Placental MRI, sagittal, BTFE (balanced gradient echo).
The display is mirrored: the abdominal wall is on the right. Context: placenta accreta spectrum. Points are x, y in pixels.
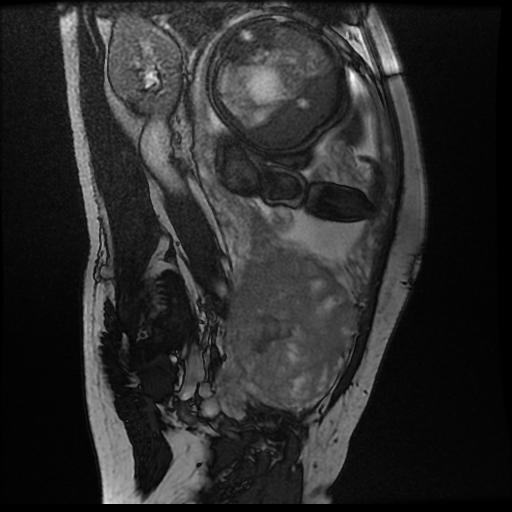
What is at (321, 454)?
Subcutaneous fat.
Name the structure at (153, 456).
Gluteal muscle.
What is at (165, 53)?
Maternal kidney.
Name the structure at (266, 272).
Placenta.